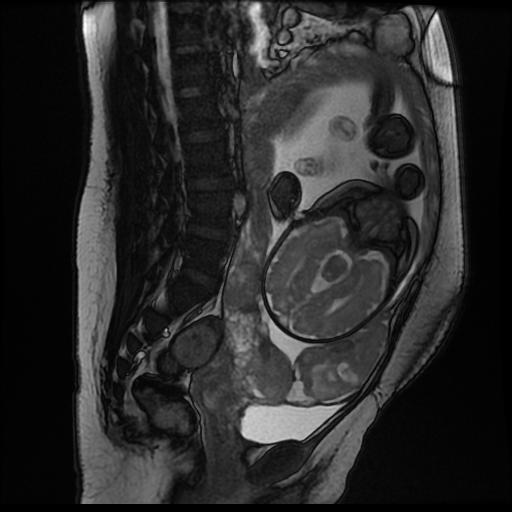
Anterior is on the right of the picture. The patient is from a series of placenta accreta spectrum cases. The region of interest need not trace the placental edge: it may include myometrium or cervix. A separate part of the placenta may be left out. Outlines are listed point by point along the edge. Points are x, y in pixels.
Placental MRI, sagittal, balanced SSFP.
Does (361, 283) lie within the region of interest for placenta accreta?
No, it is outside.
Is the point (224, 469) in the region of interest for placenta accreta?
No, it lies outside the region.
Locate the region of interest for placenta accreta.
Region of interest for placenta accreta: outline 328,60 307,60 256,91 239,131 246,211 225,280 220,342 191,380 200,414 218,419 246,405 335,403 368,379 386,344 393,305 349,337 302,350 294,367 265,335 255,303 271,232 272,138 298,103 334,81.